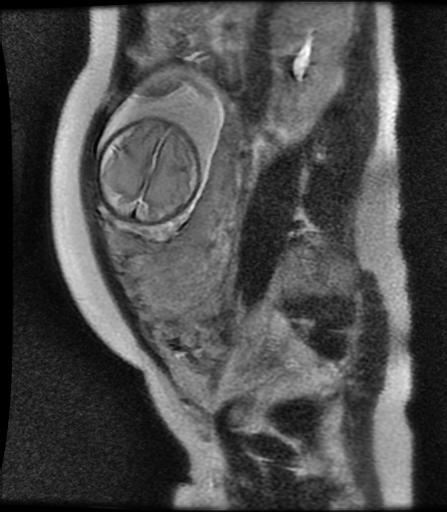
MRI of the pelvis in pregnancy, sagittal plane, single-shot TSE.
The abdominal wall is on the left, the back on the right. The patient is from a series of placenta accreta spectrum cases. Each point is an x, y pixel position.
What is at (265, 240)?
Iliopsoas muscle.
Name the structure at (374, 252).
Subcutaneous fat.
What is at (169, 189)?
Fetal brain.
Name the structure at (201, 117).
Amniotic fluid.
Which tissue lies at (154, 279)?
Placenta.